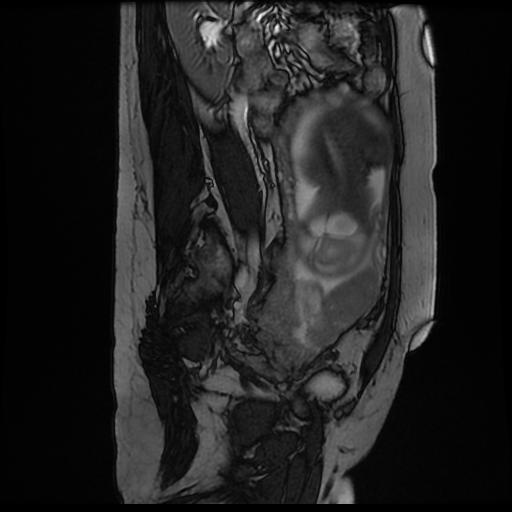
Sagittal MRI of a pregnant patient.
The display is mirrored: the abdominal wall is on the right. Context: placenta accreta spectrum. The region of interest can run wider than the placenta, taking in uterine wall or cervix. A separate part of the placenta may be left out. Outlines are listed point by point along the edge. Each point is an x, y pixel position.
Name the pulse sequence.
Balanced SSFP.
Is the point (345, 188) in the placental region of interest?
No, it is outside.
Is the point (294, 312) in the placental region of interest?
Yes, it lies within the region.
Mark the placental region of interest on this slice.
Placental region of interest: outline 278,155 285,242 254,336 267,362 291,379 365,316 380,289 381,274 373,265 364,268 335,287 324,301 322,286 312,280 295,280 291,182 287,165.